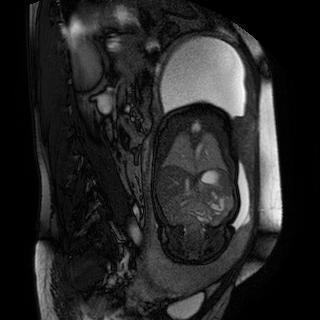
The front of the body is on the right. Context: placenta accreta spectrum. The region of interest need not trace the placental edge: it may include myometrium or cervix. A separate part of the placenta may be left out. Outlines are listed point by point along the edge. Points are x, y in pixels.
Placental MRI, sagittal, balanced steady-state free precession.
Position of the placental region of interest: outline 145,195 147,227 136,274 140,296 150,299 190,294 209,286 236,261 247,239 250,207 238,235 221,258 207,265 185,267 168,262 159,251 154,217.
- The region fills about 4% of the picture.